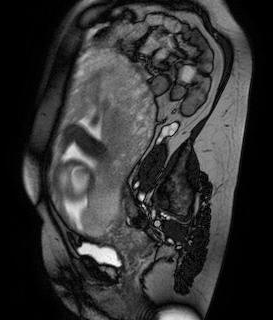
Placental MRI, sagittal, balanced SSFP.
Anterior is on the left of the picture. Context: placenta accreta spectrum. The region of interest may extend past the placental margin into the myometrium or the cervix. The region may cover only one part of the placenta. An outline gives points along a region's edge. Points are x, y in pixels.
Region of interest for placenta accreta: outline 89,47 121,53 147,81 155,109 151,136 124,184 120,228 100,236 88,236 81,216 89,205 97,163 109,157 103,130 106,102 97,99 75,118 66,109 76,60 83,48.
- The region fills about 10% of the picture.